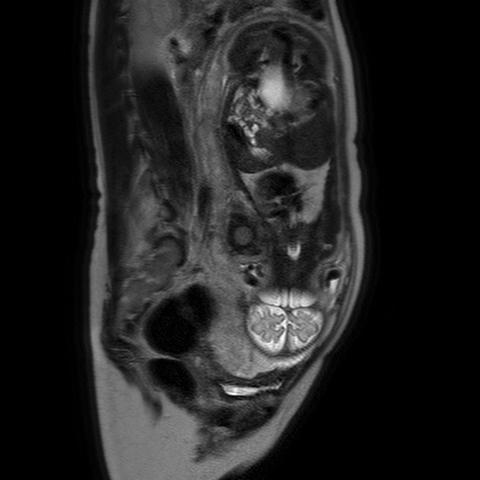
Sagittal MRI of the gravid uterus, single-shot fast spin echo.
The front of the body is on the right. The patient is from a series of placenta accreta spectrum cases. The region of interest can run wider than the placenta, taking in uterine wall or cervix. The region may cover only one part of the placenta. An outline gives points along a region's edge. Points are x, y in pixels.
Measurements: At its thickest the region of interest for placenta accreta measures about 10% of its long extent.
Position of the region of interest for placenta accreta: outline (217, 43) (199, 84) (200, 142) (211, 199) (204, 237) (204, 266) (206, 281) (217, 305) (212, 330) (212, 356) (219, 369) (232, 378) (255, 378) (265, 373) (266, 363) (248, 345) (241, 314) (244, 294) (222, 252) (218, 230) (222, 162) (214, 129) (219, 83).